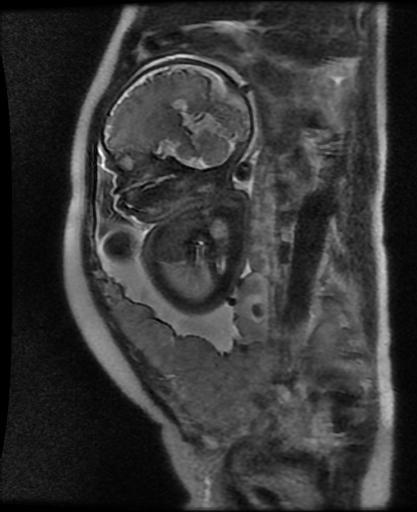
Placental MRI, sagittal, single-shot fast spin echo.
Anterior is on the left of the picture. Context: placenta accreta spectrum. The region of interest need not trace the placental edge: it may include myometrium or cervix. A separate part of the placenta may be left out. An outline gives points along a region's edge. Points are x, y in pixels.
The placental region of interest fills about 8% of the picture. From top to bottom the region covers roughly 55% of the picture.
Placental region of interest: outline 265,155 272,157 276,191 271,246 281,307 282,369 269,384 262,410 233,436 208,437 190,425 136,353 100,296 97,270 123,300 148,308 150,316 162,321 178,341 198,341 218,353 229,352 241,337 234,304 240,284 253,268 251,211.